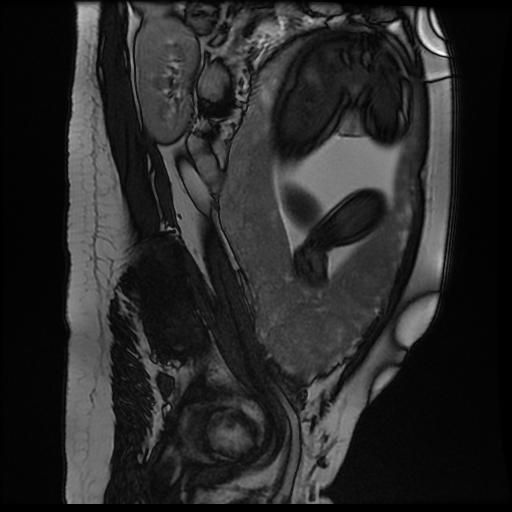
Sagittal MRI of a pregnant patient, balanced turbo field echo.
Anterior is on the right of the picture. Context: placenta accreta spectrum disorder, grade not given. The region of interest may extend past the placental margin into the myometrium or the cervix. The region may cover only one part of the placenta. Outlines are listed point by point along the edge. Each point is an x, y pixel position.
Position of the placental region of interest: outline 289,41 254,84 230,150 220,216 267,351 287,374 308,382 351,355 398,278 410,238 415,178 408,149 397,208 376,236 332,284 316,291 300,285 271,175 270,112 291,58.
The region takes up about 9% of the picture's area. It spans about 65% of the picture's height.